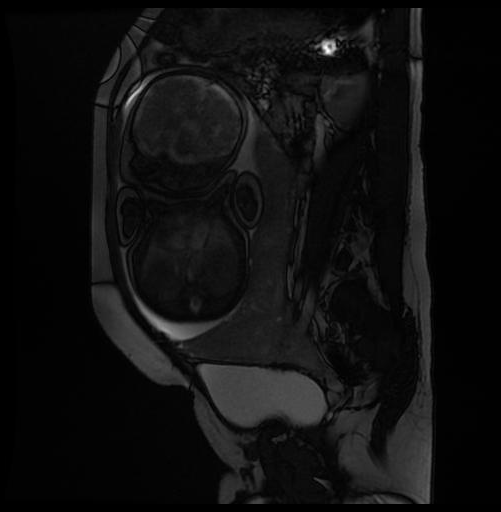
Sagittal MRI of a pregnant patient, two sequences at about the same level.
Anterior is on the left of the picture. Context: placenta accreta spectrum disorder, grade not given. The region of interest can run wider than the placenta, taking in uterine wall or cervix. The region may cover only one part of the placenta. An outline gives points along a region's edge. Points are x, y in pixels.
Image 1, balanced turbo field echo: placental region of interest, outline 268,127 287,156 298,192 285,292 302,330 313,340 319,361 316,371 218,365 194,356 182,345 232,313 248,283 253,235 264,207 257,144 260,130.
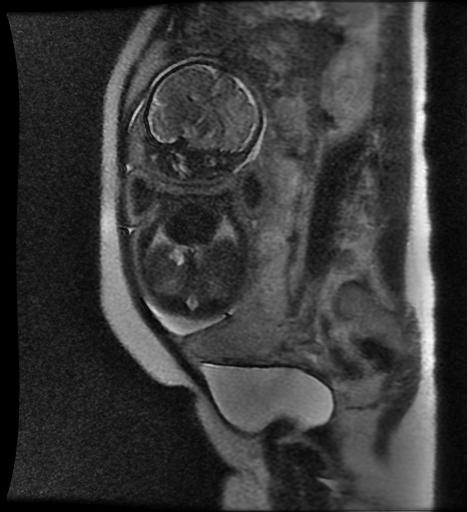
Image 2, single-shot TSE: region of interest, outline 275,103 275,116 300,168 289,293 310,343 298,361 272,364 212,362 194,356 180,342 188,335 220,325 239,306 259,248 258,223 274,204 279,189 271,158.